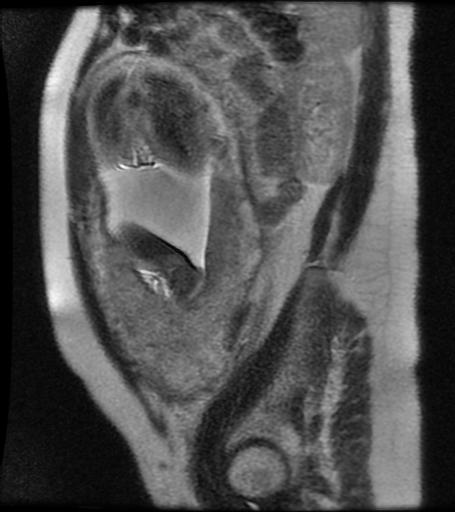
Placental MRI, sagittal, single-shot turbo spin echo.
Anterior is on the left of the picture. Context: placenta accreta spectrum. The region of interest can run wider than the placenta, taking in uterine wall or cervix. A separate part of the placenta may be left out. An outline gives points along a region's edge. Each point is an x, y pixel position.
- The placental region of interest spans about 55% of the picture's height.
- It takes up about 9% of the picture's area.
Position of the placental region of interest: outline 224,118 232,119 264,257 238,309 224,368 204,388 177,397 154,387 116,352 93,309 85,239 97,228 157,298 177,306 194,302 202,292 214,148.